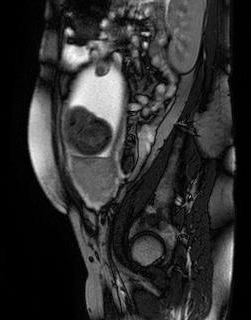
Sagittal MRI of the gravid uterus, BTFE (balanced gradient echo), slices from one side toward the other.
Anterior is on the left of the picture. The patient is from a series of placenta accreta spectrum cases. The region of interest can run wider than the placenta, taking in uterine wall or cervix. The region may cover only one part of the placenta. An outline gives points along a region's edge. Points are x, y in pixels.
Image 1: region of interest for placenta accreta, outline 71,156 87,159 106,159 111,156 116,176 116,195 96,210 86,207 67,169 67,160.
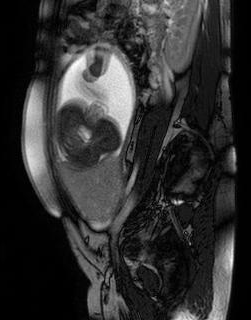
Image 2: region of interest, outline 125,154 127,172 117,211 112,221 97,229 76,209 56,167 60,161 67,168 87,171 106,158.
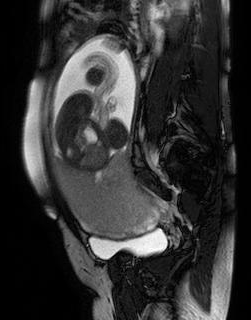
Image 3: region of interest, outline 129,148 135,178 143,189 166,203 166,213 150,231 136,237 97,237 81,227 58,190 52,157 66,168 93,173 98,183 111,159.
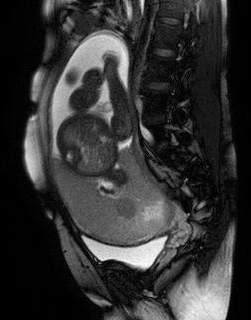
Image 4: region of interest, outline 135,145 140,146 144,162 172,202 175,225 138,245 116,245 91,237 72,219 56,190 49,167 52,155 69,173 94,180 102,195 116,197 129,183 118,155.
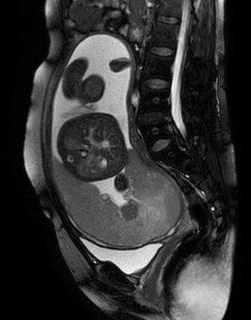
Image 5: region of interest, outline 129,151 143,154 175,181 196,223 192,227 174,238 146,241 127,249 99,245 74,226 53,182 51,158 74,180 93,186 103,203 121,210 133,201 125,171.
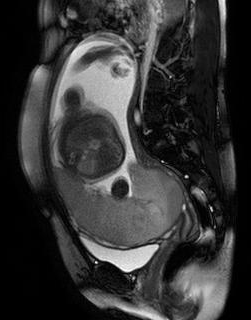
Image 6: region of interest, outline 142,149 182,181 194,209 198,235 185,241 166,240 124,249 107,247 69,219 54,188 52,168 70,174 85,189 97,188 113,197 131,199 129,163 137,162.
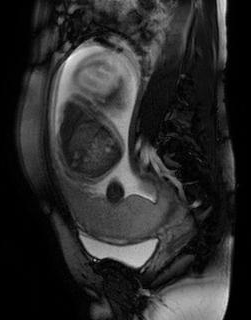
Image 7: region of interest, outline 160,178 176,193 192,220 190,229 171,240 152,236 125,244 101,241 79,229 59,189 60,180 73,190 112,205 129,196 155,203.
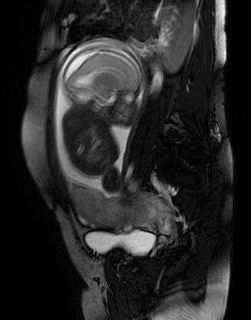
Image 8: region of interest, outline 70,180 77,186 100,192 105,199 118,199 121,203 131,203 141,195 153,195 168,205 168,234 159,234 157,226 156,232 139,227 131,227 126,231 97,229 81,223 70,203 67,191.